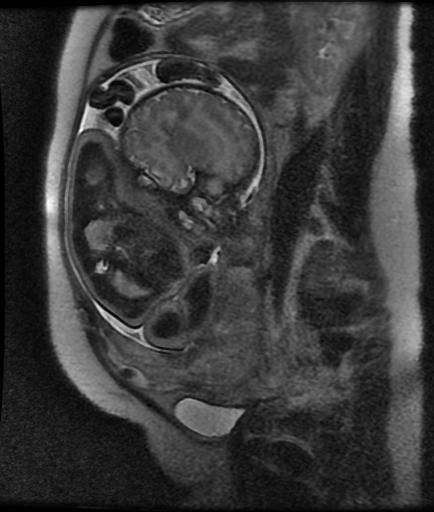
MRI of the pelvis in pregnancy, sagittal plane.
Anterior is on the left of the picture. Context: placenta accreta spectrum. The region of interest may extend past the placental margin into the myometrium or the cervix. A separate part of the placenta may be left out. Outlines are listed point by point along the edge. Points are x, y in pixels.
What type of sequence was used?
Single-shot turbo spin echo.
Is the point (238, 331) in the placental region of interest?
Yes, it lies within the region.
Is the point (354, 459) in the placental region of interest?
No, it is outside.
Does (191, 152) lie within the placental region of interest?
No, it lies outside the region.
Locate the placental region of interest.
Placental region of interest: outline 274,164 260,266 267,386 210,397 151,392 127,382 110,367 95,314 118,335 157,351 184,351 197,341 216,317 223,244.